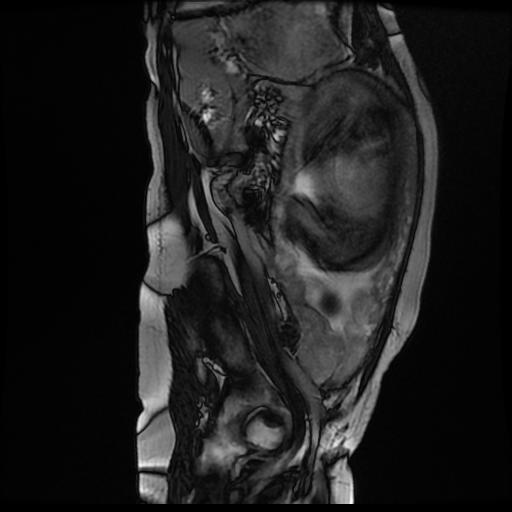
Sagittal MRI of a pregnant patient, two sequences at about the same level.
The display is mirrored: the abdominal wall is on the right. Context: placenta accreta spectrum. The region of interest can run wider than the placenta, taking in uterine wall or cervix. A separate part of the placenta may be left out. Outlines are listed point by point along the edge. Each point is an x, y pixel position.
Image 1, BTFE (balanced gradient echo): placenta accreta region of interest, outline 281,247 274,247 270,268 299,325 299,359 322,388 340,385 353,375 370,352 384,318 389,287 384,279 376,285 359,288 353,300 355,319 344,324 343,331 336,332 319,312 306,303 296,256.
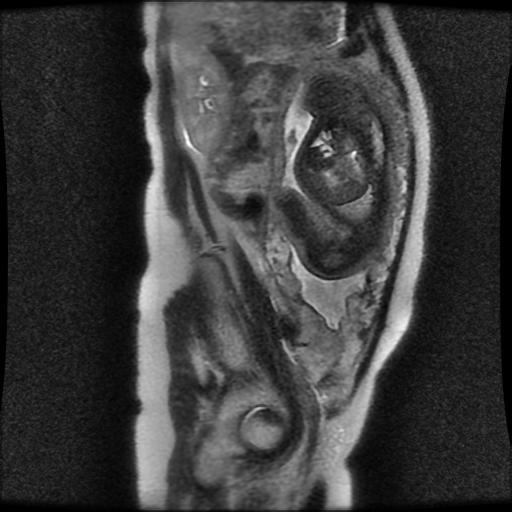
Image 2, single-shot turbo spin echo: region of interest, outline 278,249 272,251 271,264 296,315 293,349 315,393 327,401 344,394 358,365 372,323 371,272 368,285 351,295 351,313 341,317 334,330 305,303 299,282 288,270 287,251.